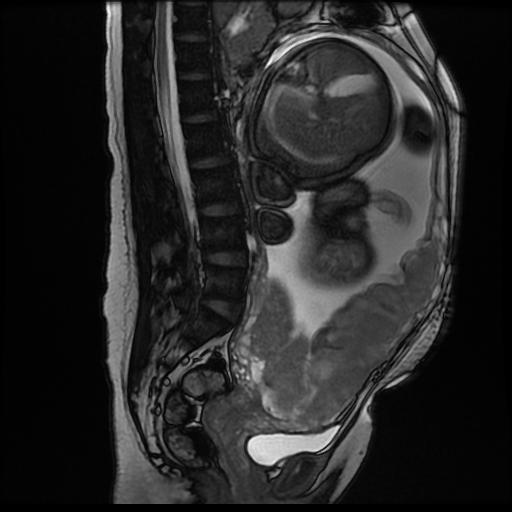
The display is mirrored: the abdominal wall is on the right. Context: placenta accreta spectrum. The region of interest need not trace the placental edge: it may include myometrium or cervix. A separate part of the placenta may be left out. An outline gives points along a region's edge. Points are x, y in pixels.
MRI of the pelvis in pregnancy, sagittal plane, balanced SSFP.
The placenta accreta region of interest fills about 9% of the picture. It spans about 40% of the picture's height.
Position of the placenta accreta region of interest: outline 432,239 406,255 400,285 374,284 349,299 311,342 301,329 291,334 283,282 265,277 261,250 248,279 244,315 229,338 232,389 202,406 206,424 235,446 255,433 324,429 345,417 435,301 442,277.